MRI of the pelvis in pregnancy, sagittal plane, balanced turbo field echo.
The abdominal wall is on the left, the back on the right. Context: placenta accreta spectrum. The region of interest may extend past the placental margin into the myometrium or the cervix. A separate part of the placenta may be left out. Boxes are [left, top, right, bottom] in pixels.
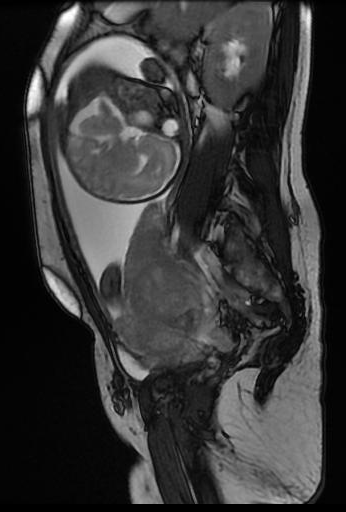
The region of interest for placenta accreta fills about 6% of the picture. It is at most about 50% as thick as it is long.
{"region of interest for placenta accreta": "box [114, 201, 217, 370]"}